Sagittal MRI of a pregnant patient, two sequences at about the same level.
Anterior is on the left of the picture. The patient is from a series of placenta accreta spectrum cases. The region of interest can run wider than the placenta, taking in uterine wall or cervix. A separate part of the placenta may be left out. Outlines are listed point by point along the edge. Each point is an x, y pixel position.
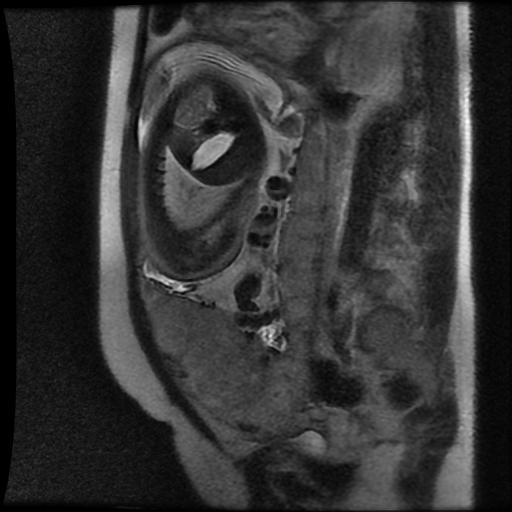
Image 1, single-shot TSE: placenta accreta region of interest, outline 319,112 322,217 304,399 291,424 272,440 236,430 194,394 143,309 144,280 219,307 264,347 283,353 280,243 299,154.
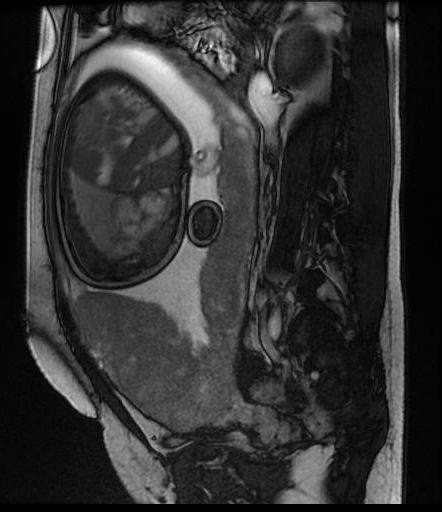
Image 2, balanced turbo field echo: region of interest, outline 220,111 254,124 260,165 253,264 233,366 237,396 222,423 191,433 167,429 117,385 77,329 75,303 86,291 144,302 178,326 188,355 209,339 202,270 224,225.